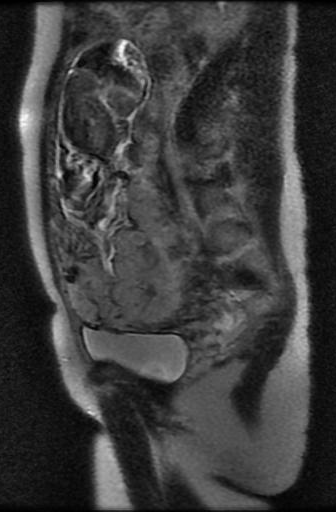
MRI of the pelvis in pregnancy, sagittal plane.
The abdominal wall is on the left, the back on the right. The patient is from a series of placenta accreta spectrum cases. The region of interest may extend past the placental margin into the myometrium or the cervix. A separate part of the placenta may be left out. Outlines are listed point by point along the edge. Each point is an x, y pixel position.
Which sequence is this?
Single-shot fast spin echo.
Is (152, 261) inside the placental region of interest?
Yes.
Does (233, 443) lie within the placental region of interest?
No, it is outside.
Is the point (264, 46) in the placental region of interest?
No.
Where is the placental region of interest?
Placental region of interest: outline 160,138 165,176 206,266 240,304 242,326 208,347 175,331 88,323 71,306 60,276 58,221 87,239 95,260 113,269 113,230 136,225 127,213 129,179.